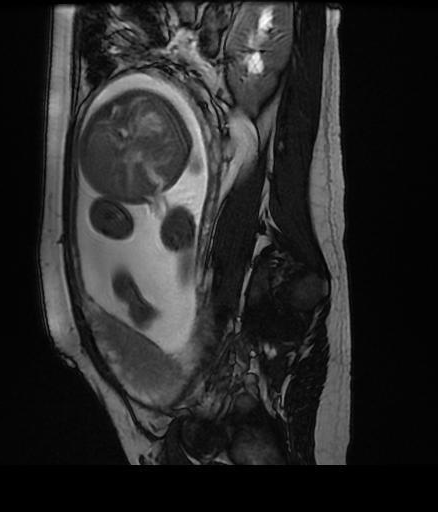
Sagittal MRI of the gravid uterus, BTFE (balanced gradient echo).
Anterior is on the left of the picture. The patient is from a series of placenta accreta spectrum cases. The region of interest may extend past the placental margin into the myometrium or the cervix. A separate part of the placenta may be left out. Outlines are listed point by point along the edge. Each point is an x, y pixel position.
Placenta accreta region of interest: outline 82,289 98,307 170,355 181,355 190,341 199,300 202,333 198,366 172,408 144,404 119,386 84,322.
- The region takes up about 3% of the picture's area.